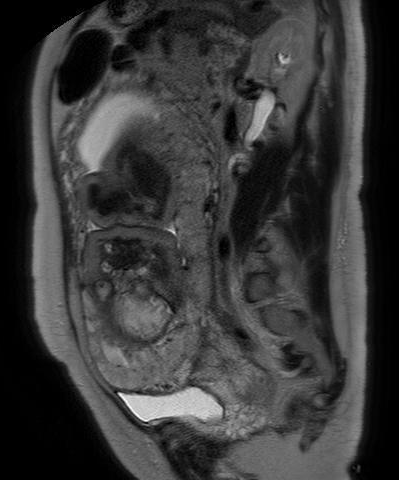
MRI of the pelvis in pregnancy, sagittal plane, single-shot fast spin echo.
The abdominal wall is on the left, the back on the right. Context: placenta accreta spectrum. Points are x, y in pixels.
Position of the maternal bowel: (89, 54).
Position of the paraspinal muscle: (327, 151) and (307, 229).
Position of the fetal trunk: (149, 179).
Position of the iliopsoas muscle: (261, 189).
Position of the maternal bladder: (198, 407).
Position of the subcutaneous fat: (141, 450).